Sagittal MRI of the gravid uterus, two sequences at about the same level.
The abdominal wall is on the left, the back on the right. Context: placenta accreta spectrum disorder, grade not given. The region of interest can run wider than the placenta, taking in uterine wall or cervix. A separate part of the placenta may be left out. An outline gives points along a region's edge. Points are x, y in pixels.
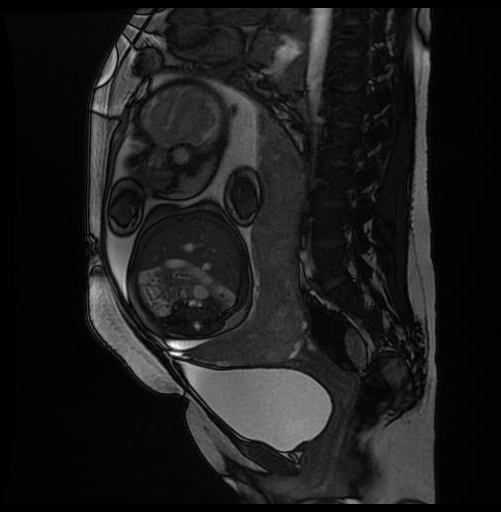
Image 1, balanced turbo field echo: placenta accreta region of interest, outline (262, 109) (290, 138) (301, 170) (303, 193) (296, 228) (299, 301) (314, 343) (353, 377) (351, 395) (341, 402) (304, 371) (216, 367) (187, 360) (183, 352) (237, 329) (255, 312) (260, 298) (251, 233) (263, 203) (264, 180) (258, 163).
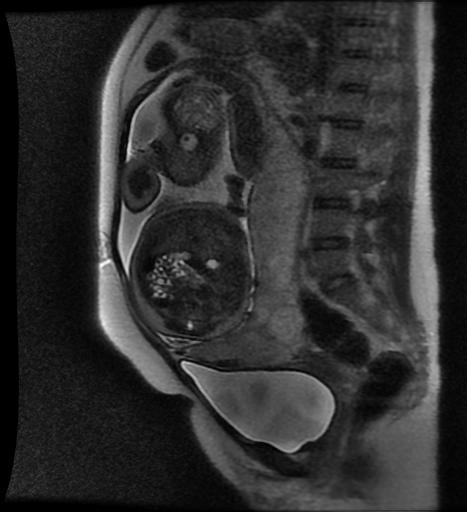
Image 2, single-shot turbo spin echo: region of interest, outline (269, 104) (303, 157) (307, 197) (296, 275) (306, 337) (314, 350) (358, 373) (361, 389) (349, 394) (331, 392) (305, 372) (222, 367) (186, 350) (238, 333) (251, 314) (257, 281) (248, 202) (266, 147).